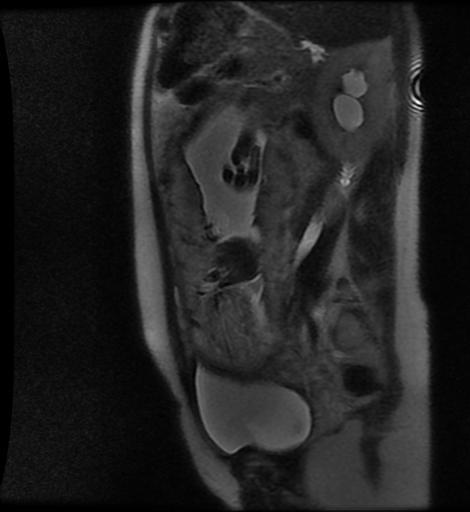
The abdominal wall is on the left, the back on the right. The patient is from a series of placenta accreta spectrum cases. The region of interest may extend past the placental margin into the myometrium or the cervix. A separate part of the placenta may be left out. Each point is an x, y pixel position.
Sagittal MRI of a pregnant patient, single-shot fast spin echo.
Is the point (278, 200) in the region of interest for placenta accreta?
Yes, it lies within the region.
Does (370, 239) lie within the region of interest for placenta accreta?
No.